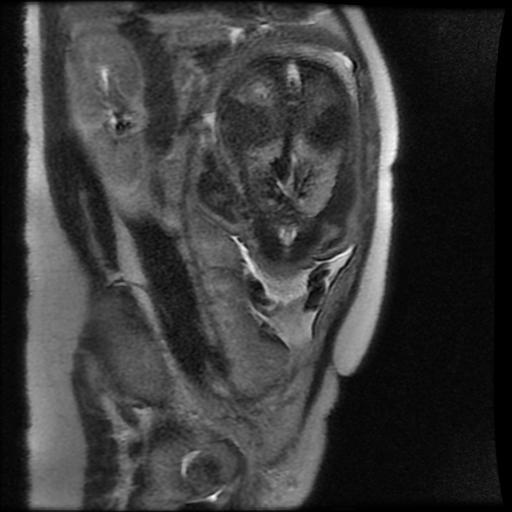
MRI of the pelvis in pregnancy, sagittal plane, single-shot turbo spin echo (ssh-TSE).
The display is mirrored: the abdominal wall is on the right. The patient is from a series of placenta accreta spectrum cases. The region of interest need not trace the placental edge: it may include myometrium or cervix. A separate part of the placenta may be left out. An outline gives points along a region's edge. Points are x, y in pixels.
The placenta accreta region of interest takes up about 4% of the picture's area.
Placenta accreta region of interest: outline (191, 206) (185, 208) (194, 282) (213, 318) (220, 353) (237, 380) (243, 401) (265, 401) (286, 380) (306, 374) (316, 360) (357, 275) (357, 253) (337, 277) (310, 340) (296, 349) (289, 348) (266, 337) (256, 325) (240, 283) (241, 258) (235, 240) (212, 228).